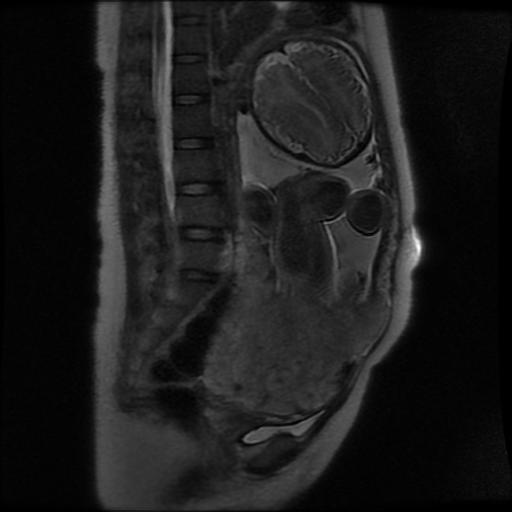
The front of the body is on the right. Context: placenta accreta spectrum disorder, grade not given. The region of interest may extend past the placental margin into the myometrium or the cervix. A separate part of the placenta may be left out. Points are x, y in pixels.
Sagittal MRI of the gravid uterus, single-shot turbo spin echo.
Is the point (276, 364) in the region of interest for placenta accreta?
Yes, it lies within the region.
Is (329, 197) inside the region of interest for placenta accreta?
No.